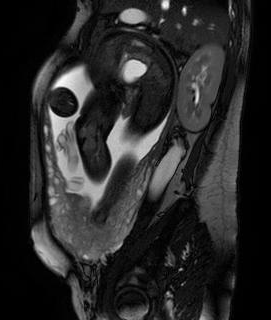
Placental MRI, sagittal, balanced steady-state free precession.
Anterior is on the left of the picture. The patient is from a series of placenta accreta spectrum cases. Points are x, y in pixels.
Position of the fetal trunk: (107, 63), (154, 86) and (110, 94).
Position of the maternal kidney: (191, 69) and (194, 117).
Position of the umbilical cord: (66, 143).
Position of the amniotic fluid: (95, 192).
Position of the placenta: (75, 202).
Position of the hip or thigh muscle: (107, 299).